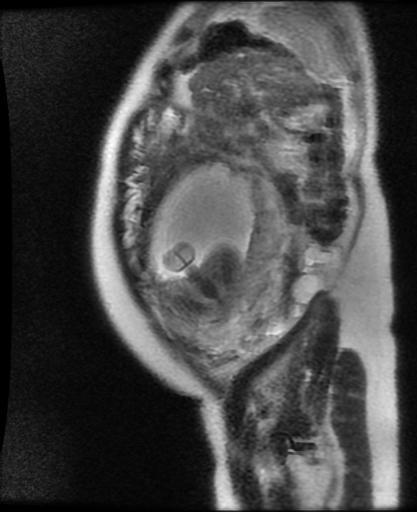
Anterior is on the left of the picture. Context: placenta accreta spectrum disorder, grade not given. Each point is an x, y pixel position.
Sagittal MRI of a pregnant patient, single-shot turbo spin echo (ssh-TSE).
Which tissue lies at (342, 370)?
Gluteal muscle.
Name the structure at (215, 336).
Placenta.
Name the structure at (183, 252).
Fetal limb.
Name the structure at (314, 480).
Hip or thigh muscle.
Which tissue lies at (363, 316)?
Subcutaneous fat.